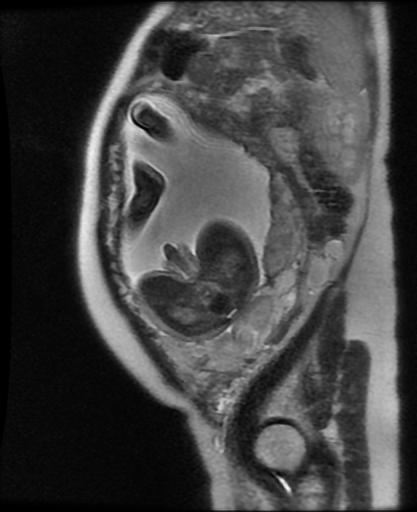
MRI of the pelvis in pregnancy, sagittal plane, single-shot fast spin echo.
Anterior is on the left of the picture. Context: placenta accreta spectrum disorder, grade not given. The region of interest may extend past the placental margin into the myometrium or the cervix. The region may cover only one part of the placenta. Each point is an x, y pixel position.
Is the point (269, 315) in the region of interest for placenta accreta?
Yes.
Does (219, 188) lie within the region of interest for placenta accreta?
No, it is outside.